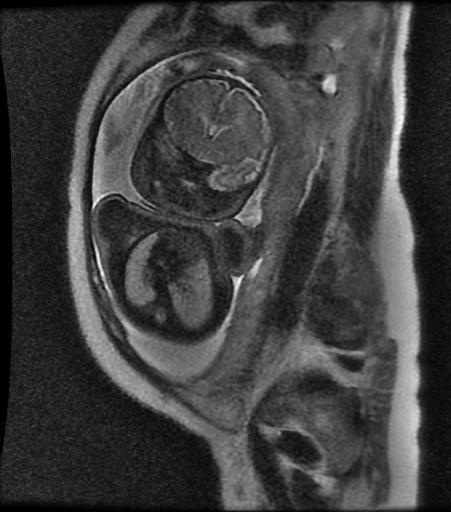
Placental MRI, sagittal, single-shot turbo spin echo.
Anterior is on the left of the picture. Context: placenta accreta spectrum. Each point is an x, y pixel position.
Position of the maternal bowel: (204, 34).
Position of the fetal brain: (186, 126).
Position of the iliopsoas muscle: (307, 235) and (286, 310).
Position of the amniotic fluid: (185, 362).